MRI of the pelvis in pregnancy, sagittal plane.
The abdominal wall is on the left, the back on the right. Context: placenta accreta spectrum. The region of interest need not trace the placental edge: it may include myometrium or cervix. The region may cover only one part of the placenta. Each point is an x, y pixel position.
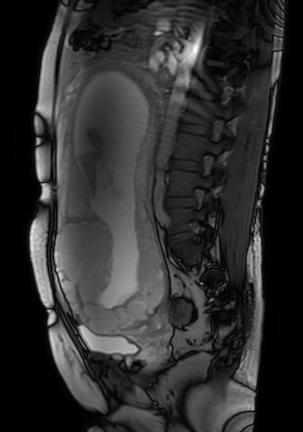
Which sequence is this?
Balanced turbo field echo.
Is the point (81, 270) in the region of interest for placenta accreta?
Yes.
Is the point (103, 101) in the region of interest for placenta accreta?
No, it is outside.